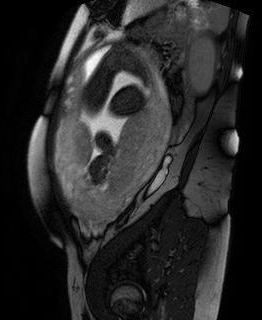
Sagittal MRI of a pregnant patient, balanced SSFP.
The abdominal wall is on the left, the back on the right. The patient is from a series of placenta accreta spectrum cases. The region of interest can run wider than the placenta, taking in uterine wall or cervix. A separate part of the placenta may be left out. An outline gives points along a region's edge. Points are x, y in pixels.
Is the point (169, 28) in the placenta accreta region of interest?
No.
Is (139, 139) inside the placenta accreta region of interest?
Yes.
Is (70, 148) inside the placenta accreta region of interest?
Yes, it is inside.
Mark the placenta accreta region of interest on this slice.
Placenta accreta region of interest: outline 160,85 169,109 167,144 144,188 116,220 105,225 95,223 64,202 54,177 54,139 59,126 75,119 86,127 91,150 84,165 85,175 104,193 126,123 151,105.